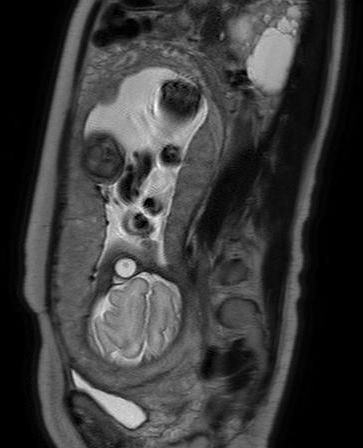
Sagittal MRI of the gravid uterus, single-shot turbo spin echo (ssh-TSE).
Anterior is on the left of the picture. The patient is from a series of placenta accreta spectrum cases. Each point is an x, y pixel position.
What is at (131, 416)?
Maternal bladder.
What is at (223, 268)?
Maternal bowel.
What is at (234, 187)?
Iliopsoas muscle.
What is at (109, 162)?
Fetal limb.
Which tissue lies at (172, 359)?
Myometrium.